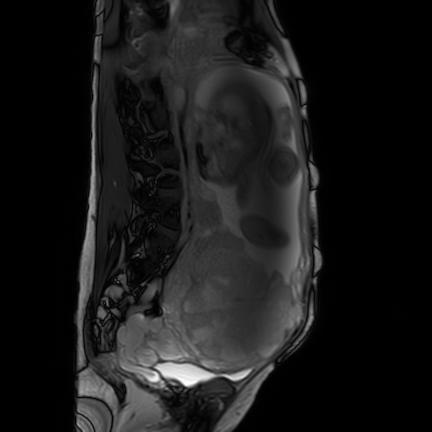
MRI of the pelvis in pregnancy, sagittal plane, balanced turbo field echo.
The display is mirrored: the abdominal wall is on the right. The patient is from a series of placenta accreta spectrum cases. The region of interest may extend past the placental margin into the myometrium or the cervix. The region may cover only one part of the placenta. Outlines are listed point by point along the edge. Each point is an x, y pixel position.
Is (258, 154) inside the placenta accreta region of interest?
No.
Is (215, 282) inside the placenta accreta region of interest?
Yes.
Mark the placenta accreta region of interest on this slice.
Placenta accreta region of interest: outline (191, 173) (193, 220) (163, 279) (163, 316) (130, 317) (125, 328) (129, 358) (145, 367) (160, 360) (193, 361) (214, 371) (260, 368) (300, 326) (302, 295) (296, 282) (285, 285) (275, 271) (268, 279) (261, 275) (260, 263) (244, 254) (242, 240) (222, 223) (211, 187).